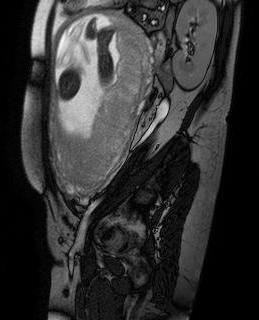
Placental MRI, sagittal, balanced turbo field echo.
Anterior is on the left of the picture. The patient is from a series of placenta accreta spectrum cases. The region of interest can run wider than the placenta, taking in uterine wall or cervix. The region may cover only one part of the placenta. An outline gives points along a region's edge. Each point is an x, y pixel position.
Placenta accreta region of interest: outline 112,10 125,15 149,39 150,89 122,164 79,211 57,187 48,142 49,116 54,97 64,133 83,139 91,135 97,112 117,80 121,61.
The region fills about 11% of the picture.